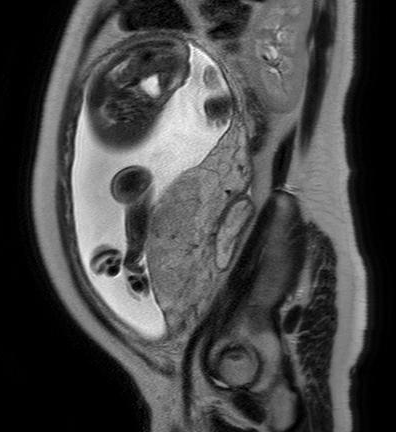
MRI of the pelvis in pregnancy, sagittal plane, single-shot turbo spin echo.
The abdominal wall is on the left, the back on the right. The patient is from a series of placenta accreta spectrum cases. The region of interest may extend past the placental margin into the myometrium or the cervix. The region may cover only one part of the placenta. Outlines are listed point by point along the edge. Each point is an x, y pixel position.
Placental region of interest: outline (205, 168) (247, 179) (218, 226) (215, 274) (207, 296) (180, 333) (169, 337) (148, 261) (153, 215) (181, 175).
The region fills about 6% of the picture.